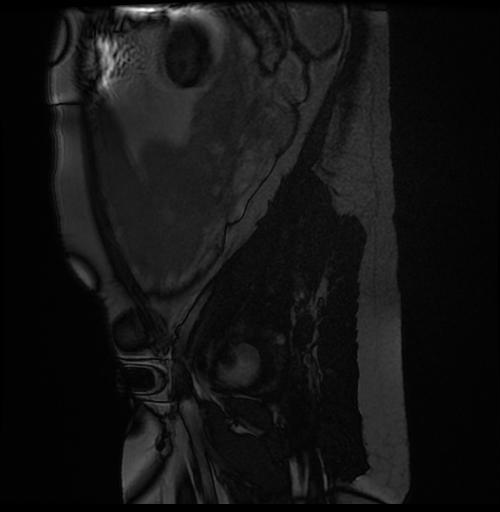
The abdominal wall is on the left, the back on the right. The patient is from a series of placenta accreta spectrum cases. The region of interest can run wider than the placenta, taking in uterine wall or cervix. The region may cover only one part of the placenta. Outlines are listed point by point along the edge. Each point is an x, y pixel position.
Sagittal MRI of a pregnant patient, balanced steady-state free precession.
The placental region of interest takes up about 8% of the picture's area. From top to bottom the region covers roughly 50% of the picture.
Placental region of interest: outline 236,31 254,40 254,90 219,254 177,291 147,292 122,256 104,206 92,120 101,105 110,113 135,176 146,181 144,148 153,140 187,143 198,104.